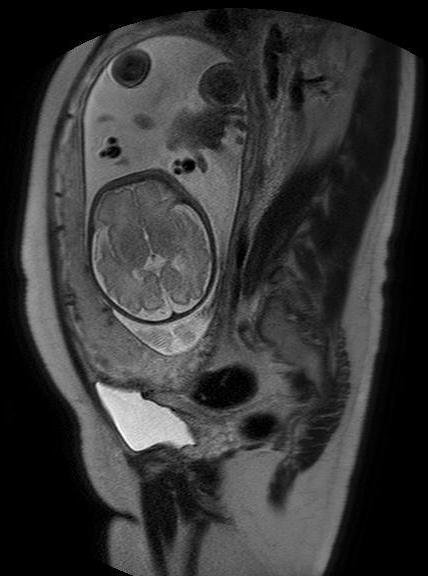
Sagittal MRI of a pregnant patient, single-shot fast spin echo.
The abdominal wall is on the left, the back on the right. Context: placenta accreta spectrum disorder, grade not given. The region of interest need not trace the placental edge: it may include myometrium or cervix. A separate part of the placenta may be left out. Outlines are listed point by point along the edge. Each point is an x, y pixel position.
The placental region of interest spans about 50% of the picture's height.
Placental region of interest: outline (79, 115) (83, 274) (111, 314) (161, 356) (198, 347) (211, 327) (211, 344) (193, 379) (176, 392) (100, 378) (75, 339) (57, 285) (51, 195) (55, 138) (66, 120).